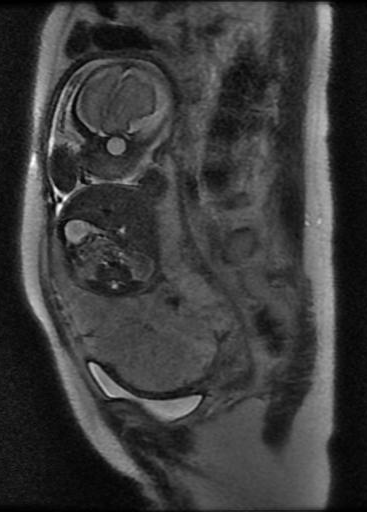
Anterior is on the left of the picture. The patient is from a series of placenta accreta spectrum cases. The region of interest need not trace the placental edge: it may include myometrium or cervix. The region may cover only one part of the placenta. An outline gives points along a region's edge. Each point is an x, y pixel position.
Sagittal MRI of a pregnant patient, single-shot TSE.
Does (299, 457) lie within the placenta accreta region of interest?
No, it is outside.
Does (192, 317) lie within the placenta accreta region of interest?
Yes, it lies within the region.
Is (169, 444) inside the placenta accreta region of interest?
No, it is outside.
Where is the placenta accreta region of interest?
Placenta accreta region of interest: outline (173, 143) (188, 225) (238, 311) (252, 351) (245, 382) (233, 388) (133, 392) (76, 339) (53, 282) (50, 226) (65, 273) (82, 291) (130, 301) (162, 289) (159, 210) (170, 188) (165, 157).